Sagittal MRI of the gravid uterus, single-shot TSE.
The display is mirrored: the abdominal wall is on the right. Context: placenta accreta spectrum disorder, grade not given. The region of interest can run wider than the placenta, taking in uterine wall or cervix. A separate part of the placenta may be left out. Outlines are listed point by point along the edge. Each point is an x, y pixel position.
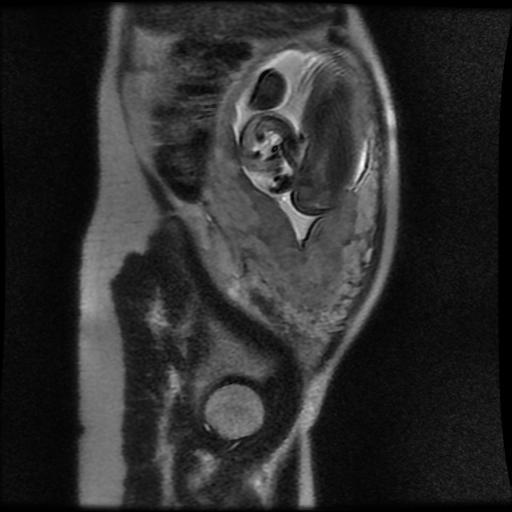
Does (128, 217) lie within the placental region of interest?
No, it is outside.
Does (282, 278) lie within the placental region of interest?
Yes, it is inside.
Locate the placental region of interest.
Placental region of interest: outline (223, 102) (204, 200) (282, 337) (320, 344) (345, 320) (366, 282) (378, 239) (382, 181) (374, 165) (335, 212) (315, 222) (301, 250) (279, 207) (241, 175) (228, 126) (231, 105).